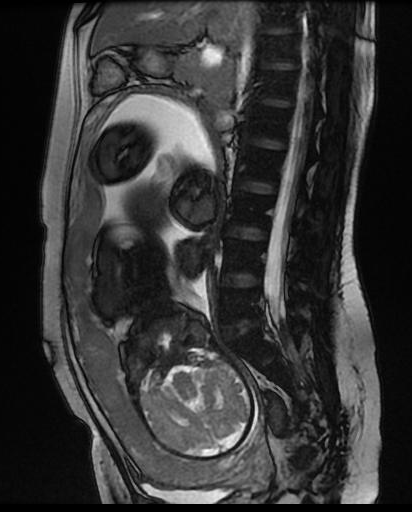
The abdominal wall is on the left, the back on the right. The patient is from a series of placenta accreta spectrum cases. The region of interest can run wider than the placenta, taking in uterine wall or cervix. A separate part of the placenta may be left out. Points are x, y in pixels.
Placental MRI, sagittal.
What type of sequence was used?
Balanced steady-state free precession.
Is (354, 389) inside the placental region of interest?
No.
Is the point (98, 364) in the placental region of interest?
Yes, it lies within the region.